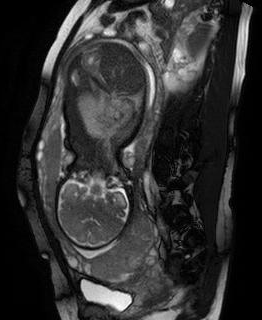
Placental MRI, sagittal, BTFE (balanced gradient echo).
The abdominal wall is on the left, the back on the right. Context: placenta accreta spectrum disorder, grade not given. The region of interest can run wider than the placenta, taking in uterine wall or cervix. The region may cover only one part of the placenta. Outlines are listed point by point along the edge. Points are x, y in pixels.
Position of the placental region of interest: outline 149,110 152,110 153,129 142,184 147,209 158,228 162,266 173,287 158,300 141,303 125,285 100,281 74,271 65,259 39,193 37,145 59,126 60,152 53,202 56,224 79,254 88,261 96,260 109,253 121,241 135,214 136,144 145,132.
The region fills about 9% of the picture. From top to bottom the region covers roughly 60% of the picture.